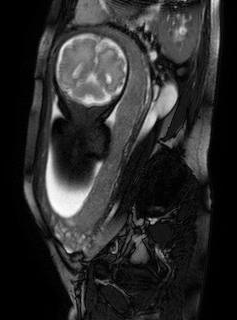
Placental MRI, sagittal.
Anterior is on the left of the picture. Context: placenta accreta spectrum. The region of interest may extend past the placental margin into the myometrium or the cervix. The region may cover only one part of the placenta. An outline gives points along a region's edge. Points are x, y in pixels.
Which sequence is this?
Balanced steady-state free precession.
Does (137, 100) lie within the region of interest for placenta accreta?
Yes, it lies within the region.
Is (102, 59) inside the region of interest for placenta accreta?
No, it is outside.
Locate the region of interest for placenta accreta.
Region of interest for placenta accreta: outline (104, 25) (118, 25) (133, 38) (144, 53) (150, 76) (151, 98) (92, 240) (81, 251) (71, 252) (51, 231) (48, 215) (70, 220) (90, 200) (108, 159) (120, 105) (131, 77) (129, 54) (118, 41) (106, 33).